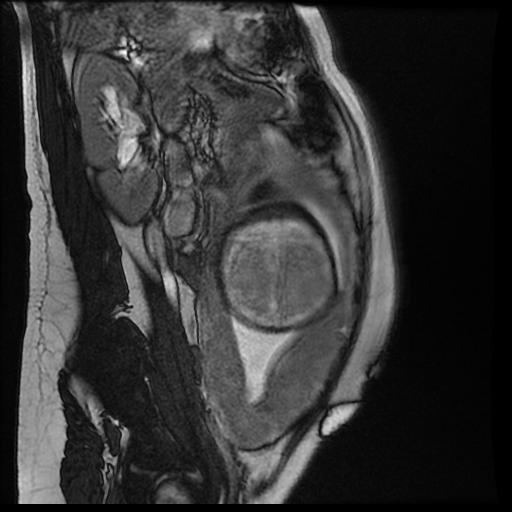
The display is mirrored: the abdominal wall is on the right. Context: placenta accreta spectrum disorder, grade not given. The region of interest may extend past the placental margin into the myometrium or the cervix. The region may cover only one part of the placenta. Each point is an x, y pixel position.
Placental MRI, sagittal, balanced turbo field echo.
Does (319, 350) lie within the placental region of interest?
Yes, it is inside.
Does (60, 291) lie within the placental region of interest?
No.
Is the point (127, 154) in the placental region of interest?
No, it lies outside the region.